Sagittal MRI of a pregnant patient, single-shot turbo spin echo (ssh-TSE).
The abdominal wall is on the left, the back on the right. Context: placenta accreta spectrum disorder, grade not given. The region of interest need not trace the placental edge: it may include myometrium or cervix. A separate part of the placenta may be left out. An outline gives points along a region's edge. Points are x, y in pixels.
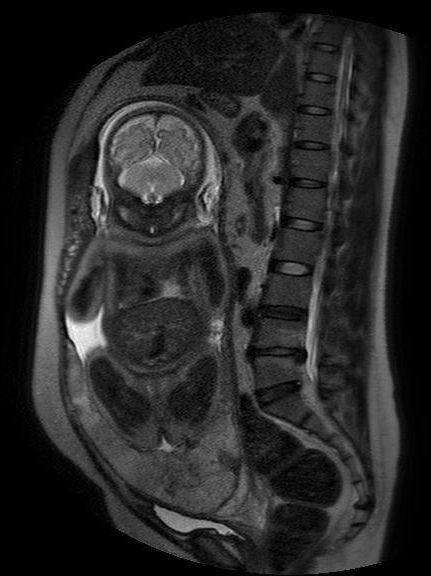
- From top to bottom the region of interest for placenta accreta covers roughly 35% of the picture.
- It takes up about 5% of the picture's area.
Region of interest for placenta accreta: outline 227,326 241,442 262,501 258,517 250,523 180,511 160,504 127,482 77,419 66,380 66,339 80,360 88,404 120,441 141,451 187,448 198,437 216,404.